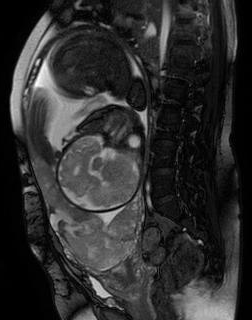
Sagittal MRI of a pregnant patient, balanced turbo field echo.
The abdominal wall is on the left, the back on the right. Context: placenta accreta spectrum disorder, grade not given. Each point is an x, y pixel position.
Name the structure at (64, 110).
Amniotic fluid.
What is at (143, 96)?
Fetal limb.
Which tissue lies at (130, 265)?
Placenta.
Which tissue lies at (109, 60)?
Fetal trunk.
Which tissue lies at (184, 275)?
Rectum or sigmoid colon.